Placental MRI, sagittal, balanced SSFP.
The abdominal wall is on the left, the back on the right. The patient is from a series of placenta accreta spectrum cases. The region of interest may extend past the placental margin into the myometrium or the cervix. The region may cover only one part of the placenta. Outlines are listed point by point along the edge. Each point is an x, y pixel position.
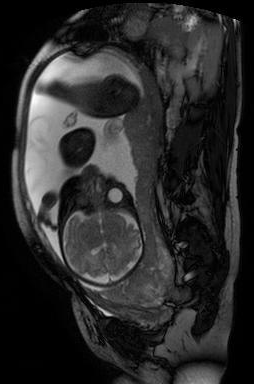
Position of the region of interest for placenta accreta: outline 152,92 159,94 162,112 162,153 153,193 174,269 162,299 167,308 165,318 155,324 116,314 83,292 84,289 92,293 103,292 125,281 139,266 147,248 145,223 137,206 137,165 128,141 125,118 145,95.
From top to bottom the region covers roughly 60% of the picture.